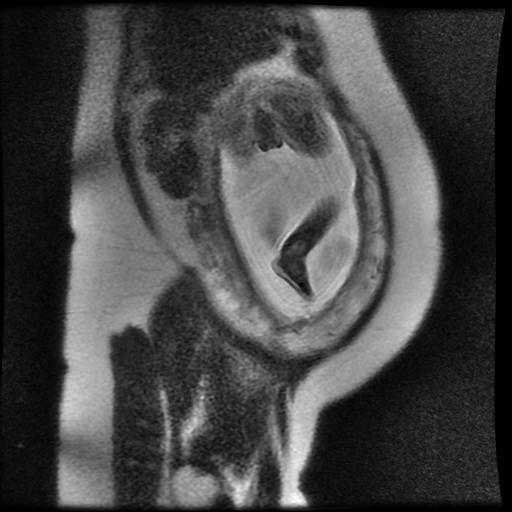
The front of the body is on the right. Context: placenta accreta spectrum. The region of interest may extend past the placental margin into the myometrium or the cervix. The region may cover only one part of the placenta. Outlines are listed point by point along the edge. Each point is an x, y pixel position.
Sagittal MRI of the gravid uterus, single-shot fast spin echo.
Position of the region of interest for placenta accreta: outline 354,124 340,126 356,152 359,265 337,303 307,323 278,325 261,304 240,269 215,199 201,178 200,230 211,279 222,304 233,321 286,355 322,348 345,330 381,277 386,208 371,153.
The region spans about 45% of the picture's height. It fills about 4% of the picture.